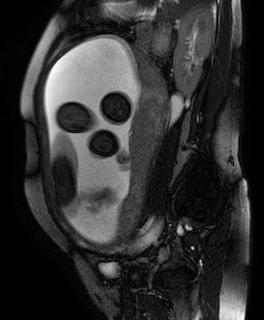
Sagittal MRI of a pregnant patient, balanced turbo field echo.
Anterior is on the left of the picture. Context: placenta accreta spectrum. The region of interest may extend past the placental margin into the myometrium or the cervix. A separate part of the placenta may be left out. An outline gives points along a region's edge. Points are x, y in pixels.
{"placenta accreta region of interest": "outline 135,44 147,52 161,71 169,94 168,117 147,184 143,211 133,244 125,253 107,252 104,250 115,240 119,214 130,189 129,137 143,91 132,46"}
The region takes up about 6% of the picture's area. At its thickest the region measures about 15% of its long extent.